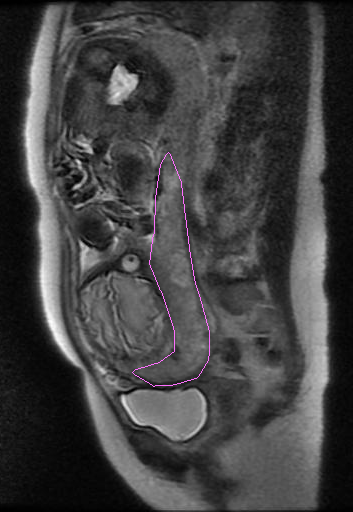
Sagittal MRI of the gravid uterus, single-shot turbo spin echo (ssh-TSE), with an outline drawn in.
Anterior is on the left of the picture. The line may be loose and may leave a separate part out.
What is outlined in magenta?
The placenta accreta region of interest. At its thickest the region measures about 15% of its long extent. It spans about 45% of the picture's height.